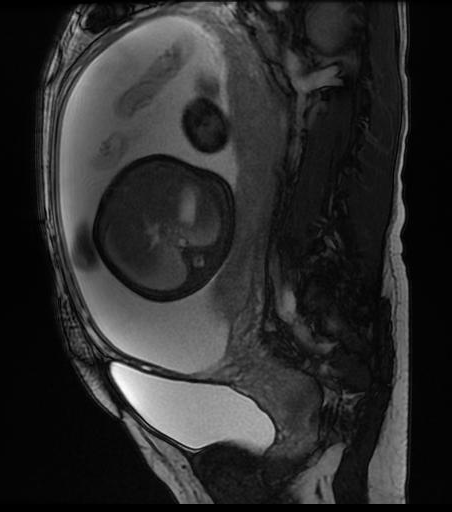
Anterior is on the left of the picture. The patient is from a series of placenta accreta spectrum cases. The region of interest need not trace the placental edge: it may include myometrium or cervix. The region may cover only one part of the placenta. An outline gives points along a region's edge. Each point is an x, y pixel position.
Placental MRI, sagittal, balanced turbo field echo.
{"region of interest for placenta accreta": "outline 213,16 250,25 290,98 285,170 265,261 260,340 268,357 318,383 318,394 293,414 268,414 232,384 193,375 221,360 232,329 218,284 233,257 240,204 228,51"}
At its thickest the region measures about 15% of its long extent. From top to bottom the region covers roughly 80% of the picture.